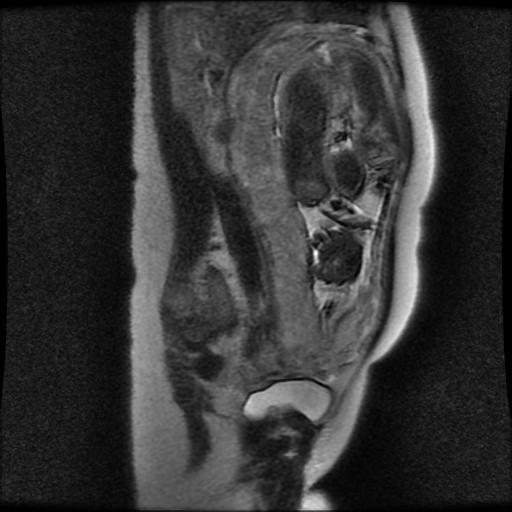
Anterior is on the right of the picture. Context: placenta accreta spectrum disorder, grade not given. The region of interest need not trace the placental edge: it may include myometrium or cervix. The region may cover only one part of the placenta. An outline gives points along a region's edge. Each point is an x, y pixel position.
MRI of the pelvis in pregnancy, sagittal plane, single-shot turbo spin echo (ssh-TSE).
Position of the placenta accreta region of interest: outline 280,30 265,34 232,69 226,93 229,155 268,275 265,331 272,355 287,376 310,379 354,359 382,313 382,283 326,332 311,299 302,226 276,176 272,141 273,83 318,41.
The region takes up about 7% of the picture's area.